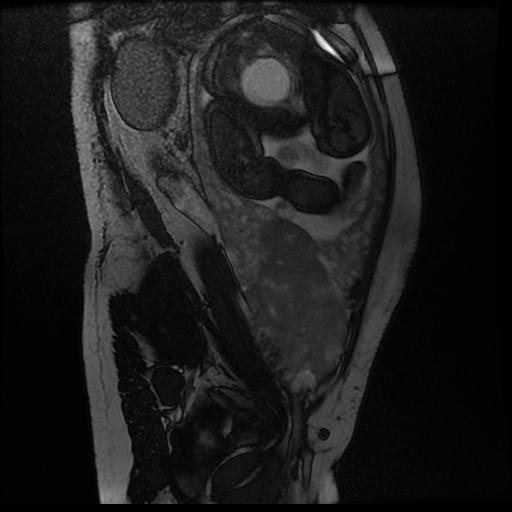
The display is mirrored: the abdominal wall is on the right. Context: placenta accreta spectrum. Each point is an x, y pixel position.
Sagittal MRI of the gravid uterus, balanced SSFP.
{"maternal kidney": "(136, 74)", "fetal limb": "(253, 179)", "placenta": "(298, 256) and (311, 327)", "iliopsoas muscle": "(236, 345)", "gluteal muscle": "(140, 408)"}